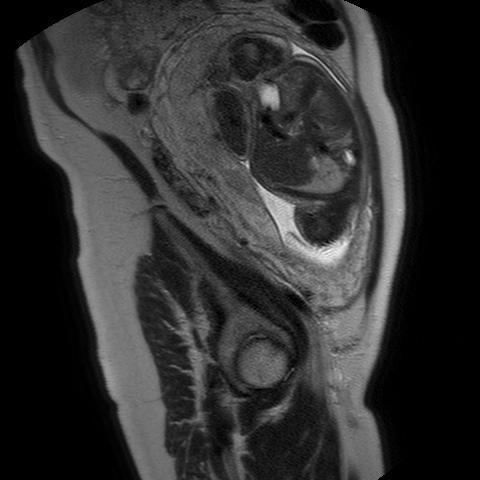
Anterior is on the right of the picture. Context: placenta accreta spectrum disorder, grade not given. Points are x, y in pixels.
Sagittal MRI of a pregnant patient, single-shot TSE.
Subcutaneous fat: (78, 66), (118, 239) and (345, 371).
Fetal trunk: (277, 163).
Placenta: (256, 216).
Gluteal muscle: (167, 265).
Iliopsoas muscle: (250, 288).
Hip or thigh muscle: (299, 432).